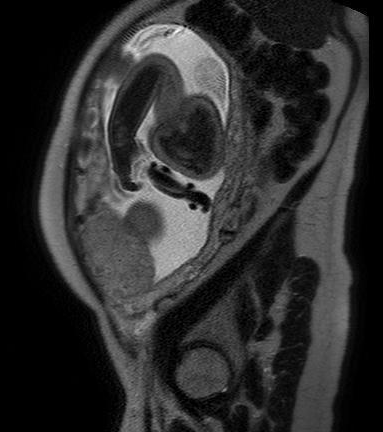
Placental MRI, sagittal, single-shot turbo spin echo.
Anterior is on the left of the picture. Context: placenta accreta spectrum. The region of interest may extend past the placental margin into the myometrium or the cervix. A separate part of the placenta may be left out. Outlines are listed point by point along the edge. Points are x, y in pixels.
Region of interest for placenta accreta: outline 101,206 111,210 147,249 152,276 145,306 124,308 111,304 86,264 76,230.
The region is at most about 55% as thick as it is long. From top to bottom the region covers roughly 25% of the picture.